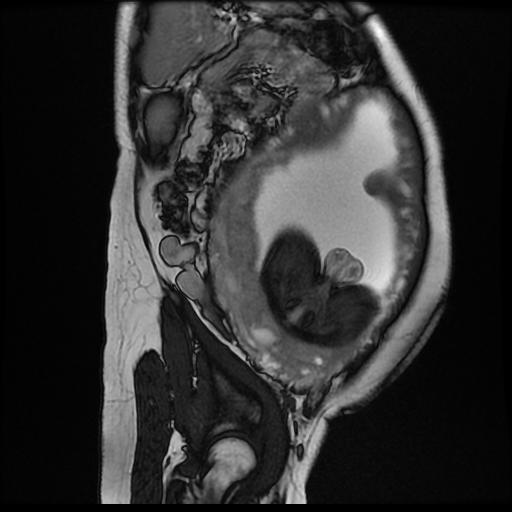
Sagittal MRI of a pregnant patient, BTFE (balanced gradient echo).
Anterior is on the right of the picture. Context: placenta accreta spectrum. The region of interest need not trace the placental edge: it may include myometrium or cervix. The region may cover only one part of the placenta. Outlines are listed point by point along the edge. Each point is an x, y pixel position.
The placenta accreta region of interest is at most about 15% as thick as it is long. It takes up about 6% of the picture's area.
Position of the placenta accreta region of interest: outline 350,88 301,102 264,145 236,165 207,219 210,275 233,332 234,346 247,352 265,372 304,387 334,376 356,358 375,319 331,348 289,341 280,334 269,320 258,289 257,256 261,249 252,203 263,169 287,158 293,149 320,145 334,136 358,92.